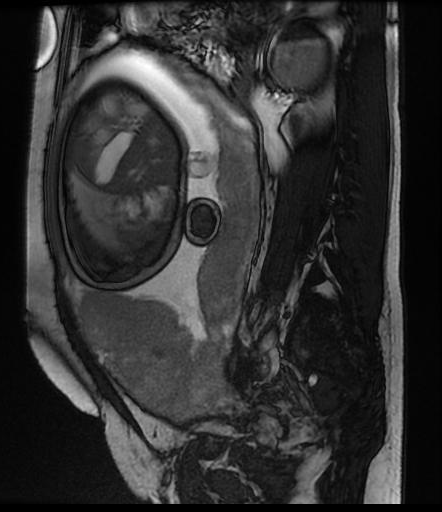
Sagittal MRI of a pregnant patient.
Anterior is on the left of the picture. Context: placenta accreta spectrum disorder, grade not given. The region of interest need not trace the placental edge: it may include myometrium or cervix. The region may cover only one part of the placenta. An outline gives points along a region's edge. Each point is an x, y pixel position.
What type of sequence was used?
Balanced steady-state free precession.
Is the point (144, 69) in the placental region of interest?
No, it lies outside the region.
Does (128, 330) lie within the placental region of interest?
Yes, it is inside.
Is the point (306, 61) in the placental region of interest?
No, it lies outside the region.
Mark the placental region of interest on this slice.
Placental region of interest: outline 219,119 260,140 259,240 225,378 241,405 234,416 178,423 145,411 103,367 74,307 85,291 166,303 198,352 206,333 199,277 223,209 217,192.